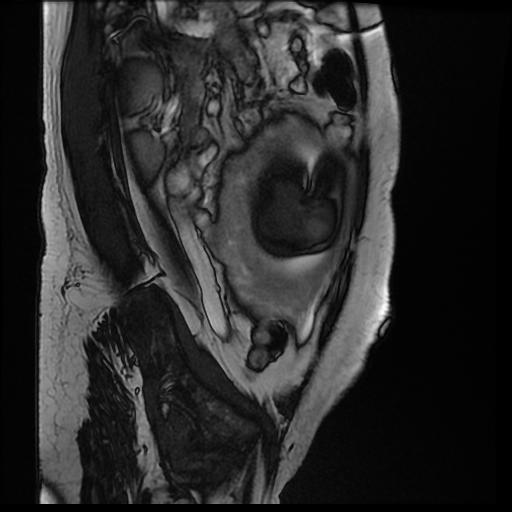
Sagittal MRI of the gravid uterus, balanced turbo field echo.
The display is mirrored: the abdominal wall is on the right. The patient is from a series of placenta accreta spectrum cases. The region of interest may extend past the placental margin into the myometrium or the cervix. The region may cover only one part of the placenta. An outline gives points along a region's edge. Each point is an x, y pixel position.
Measurements: The region of interest for placenta accreta is at most about 25% as thick as it is long. From top to bottom the region covers roughly 40% of the picture.
Position of the region of interest for placenta accreta: outline 297,113 257,132 243,152 233,151 219,188 215,251 236,299 254,316 301,312 318,300 343,257 343,249 317,268 293,275 259,257 251,241 248,196 258,167 279,145 295,139 320,145 321,135 314,122.